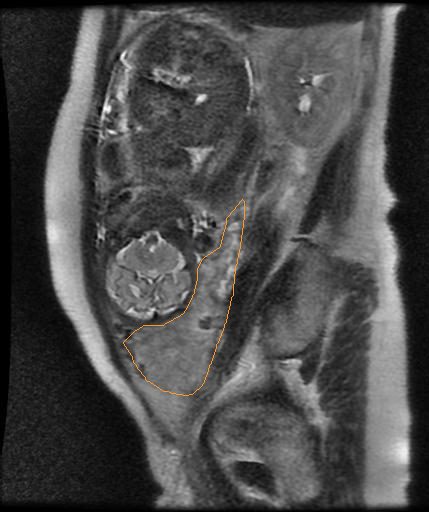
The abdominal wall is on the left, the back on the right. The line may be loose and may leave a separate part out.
MRI of the pelvis in pregnancy, sagittal plane, single-shot turbo spin echo (ssh-TSE), with an outline drawn in.
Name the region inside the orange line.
The region of interest for placenta accreta. From top to bottom the region covers roughly 40% of the picture.